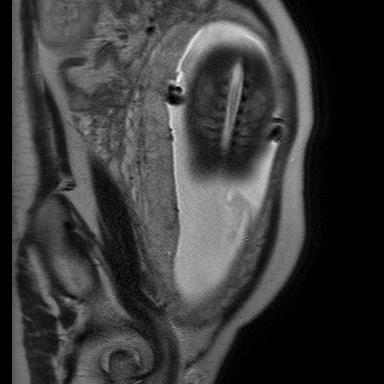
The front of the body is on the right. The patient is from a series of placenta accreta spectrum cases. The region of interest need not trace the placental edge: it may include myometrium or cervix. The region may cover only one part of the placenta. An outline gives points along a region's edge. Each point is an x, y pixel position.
MRI of the pelvis in pregnancy, sagittal plane, single-shot TSE.
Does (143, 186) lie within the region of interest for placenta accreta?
Yes, it is inside.
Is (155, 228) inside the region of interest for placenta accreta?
Yes.
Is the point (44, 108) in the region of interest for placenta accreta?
No.
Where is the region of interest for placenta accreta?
Region of interest for placenta accreta: outline 193,21 173,29 154,46 137,75 126,112 122,160 127,201 150,290 165,310 180,310 172,288 172,256 179,234 161,92 198,27.